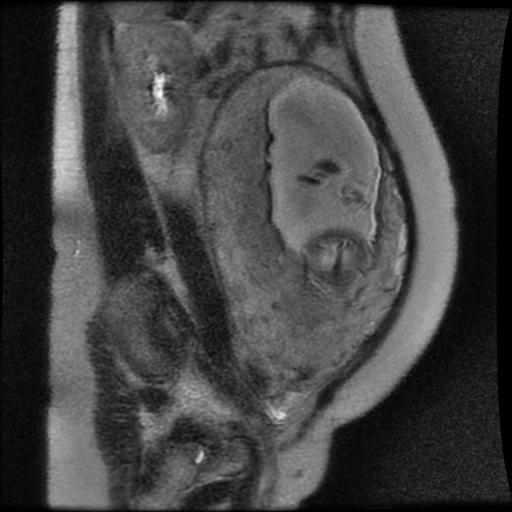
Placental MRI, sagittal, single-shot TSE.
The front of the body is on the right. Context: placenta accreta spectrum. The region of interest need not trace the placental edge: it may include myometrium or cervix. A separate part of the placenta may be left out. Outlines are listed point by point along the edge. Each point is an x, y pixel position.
- From top to bottom the region of interest for placenta accreta covers roughly 65% of the picture.
Region of interest for placenta accreta: outline 283,63 252,73 229,93 201,150 204,206 237,312 240,371 255,396 276,406 302,403 383,320 402,280 406,236 400,184 375,134 382,206 372,262 336,300 311,289 303,254 270,219 269,110 290,79 328,75 327,69.